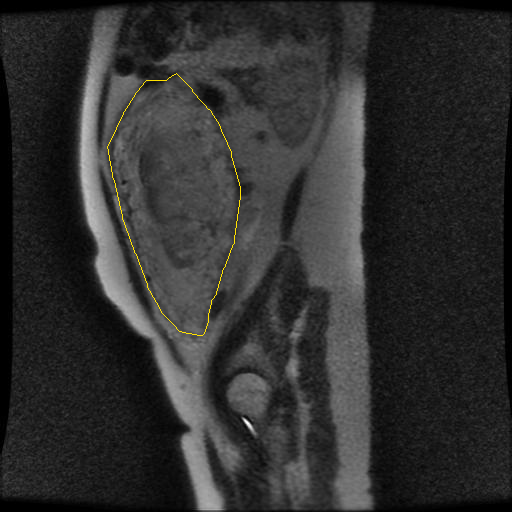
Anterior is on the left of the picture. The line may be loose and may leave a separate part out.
Sagittal MRI of a pregnant patient, single-shot TSE, with an outline drawn in.
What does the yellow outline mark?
The placental region of interest. At its thickest the region measures about 45% of its long extent.